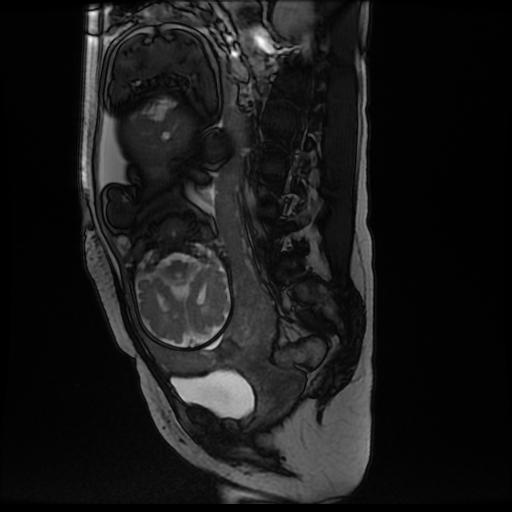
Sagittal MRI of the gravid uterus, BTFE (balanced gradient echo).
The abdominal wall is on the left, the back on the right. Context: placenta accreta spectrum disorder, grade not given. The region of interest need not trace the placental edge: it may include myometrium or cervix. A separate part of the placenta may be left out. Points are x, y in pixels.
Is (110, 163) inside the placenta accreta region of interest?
No.
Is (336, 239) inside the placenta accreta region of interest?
No.
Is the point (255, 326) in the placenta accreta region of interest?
Yes, it lies within the region.